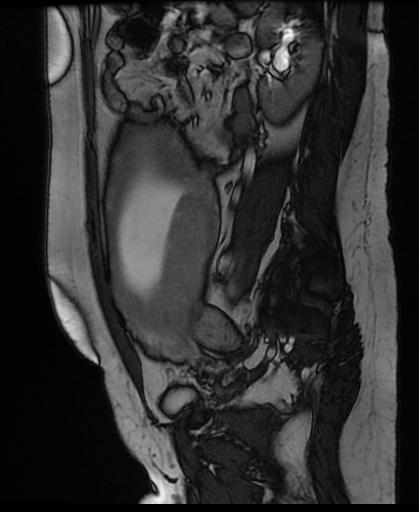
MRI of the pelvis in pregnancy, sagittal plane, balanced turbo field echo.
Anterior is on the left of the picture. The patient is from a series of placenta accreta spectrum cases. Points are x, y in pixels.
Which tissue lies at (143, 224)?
Amniotic fluid.
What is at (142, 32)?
Maternal bowel.
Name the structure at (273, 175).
Iliopsoas muscle.
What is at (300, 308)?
Hip bone.
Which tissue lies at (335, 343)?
Gluteal muscle.